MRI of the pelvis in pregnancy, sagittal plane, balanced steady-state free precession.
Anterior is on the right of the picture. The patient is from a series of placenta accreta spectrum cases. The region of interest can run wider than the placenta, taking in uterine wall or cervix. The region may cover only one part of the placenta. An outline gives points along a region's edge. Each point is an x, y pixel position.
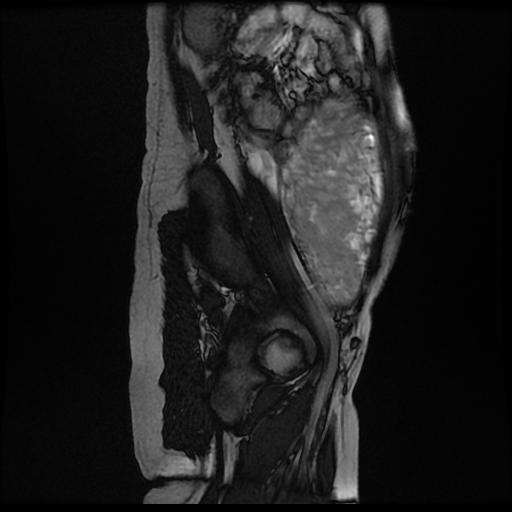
- The placental region of interest takes up about 5% of the picture's area.
- From top to bottom the region covers roughly 40% of the picture.
Position of the placental region of interest: outline 327,103 308,115 278,180 281,207 300,259 324,297 333,301 349,297 358,288 379,172 376,147 362,116 356,109.